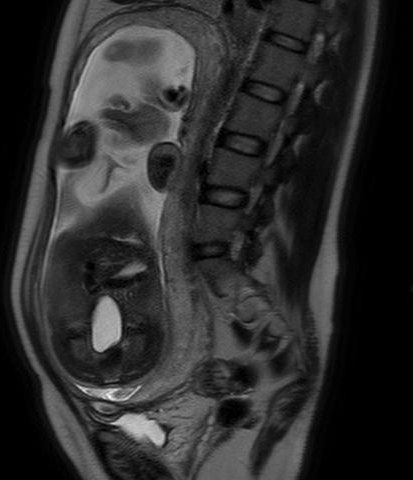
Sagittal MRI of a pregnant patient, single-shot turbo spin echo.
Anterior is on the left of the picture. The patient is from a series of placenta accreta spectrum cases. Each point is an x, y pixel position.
Position of the myometrium: (178, 19).
Position of the placenta: (208, 59).
Position of the amniotic fluid: (132, 173).
Position of the fetal trunk: (107, 327).